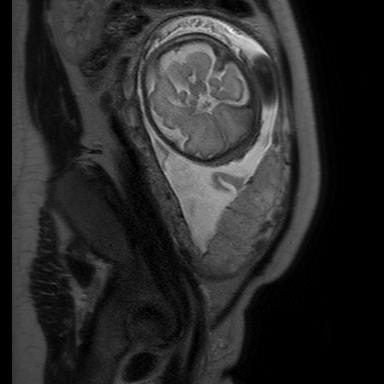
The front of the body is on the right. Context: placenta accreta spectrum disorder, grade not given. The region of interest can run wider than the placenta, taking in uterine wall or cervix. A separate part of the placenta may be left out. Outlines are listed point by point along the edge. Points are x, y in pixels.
Placental MRI, sagittal, single-shot fast spin echo.
Placenta accreta region of interest: outline 274,147 221,217 212,251 196,260 194,269 206,278 245,266 262,253 272,234 290,190 285,158.
- At its thickest the region measures about 35% of its long extent.
- It fills about 4% of the picture.